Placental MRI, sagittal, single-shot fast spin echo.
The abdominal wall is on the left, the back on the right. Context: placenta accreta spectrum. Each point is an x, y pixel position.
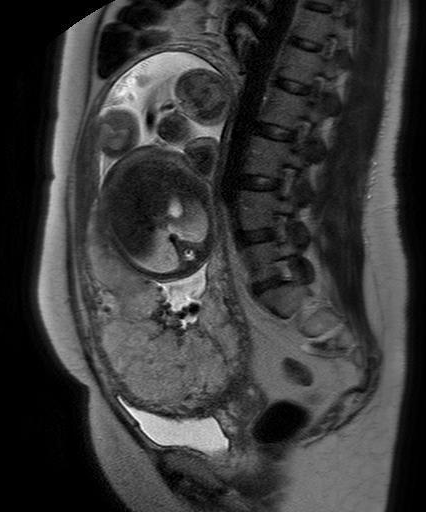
Amniotic fluid: (130, 93).
Subcutaneous fat: (379, 282).
Placenta: (114, 337).
Rectum or sigmoid colon: (280, 423).